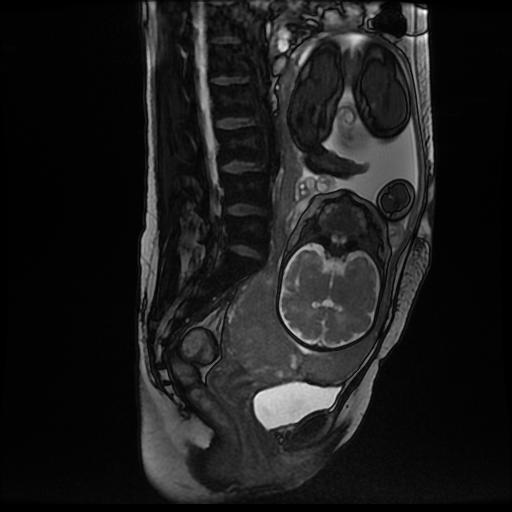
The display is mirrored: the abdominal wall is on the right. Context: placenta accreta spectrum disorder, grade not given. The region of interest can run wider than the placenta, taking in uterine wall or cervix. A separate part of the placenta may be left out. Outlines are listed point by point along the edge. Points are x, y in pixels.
Placental MRI, sagittal, balanced SSFP.
From top to bottom the placental region of interest covers roughly 65% of the picture.
{"placental region of interest": "outline (291, 60) (279, 76) (277, 90) (281, 161) (271, 197) (273, 241) (269, 259) (242, 282) (235, 293) (223, 325) (221, 358) (207, 375) (207, 381) (229, 402) (244, 402) (264, 386) (290, 380) (316, 385) (341, 384) (371, 349) (389, 310) (389, 304) (382, 307) (377, 325) (360, 342) (325, 355) (297, 352) (275, 319) (272, 290) (292, 189) (300, 169) (299, 154) (286, 123) (286, 93) (294, 66)"}